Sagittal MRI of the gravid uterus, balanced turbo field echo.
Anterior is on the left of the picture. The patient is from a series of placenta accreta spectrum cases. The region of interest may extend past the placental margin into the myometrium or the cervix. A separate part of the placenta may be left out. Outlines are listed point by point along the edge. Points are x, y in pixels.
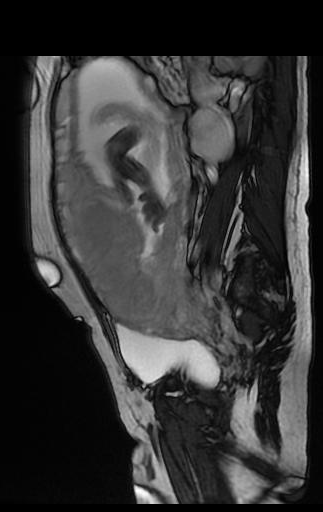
{"placenta accreta region of interest": "outline (178, 121) (190, 160) (194, 196) (188, 266) (191, 277) (202, 284) (221, 314) (226, 331) (223, 346) (214, 354) (194, 337) (148, 337) (115, 321) (69, 251) (60, 218) (59, 190) (92, 190) (114, 200) (141, 233) (137, 261) (153, 275) (161, 262) (165, 226) (175, 198) (170, 145)"}
The region fills about 10% of the picture. It spans about 45% of the picture's height.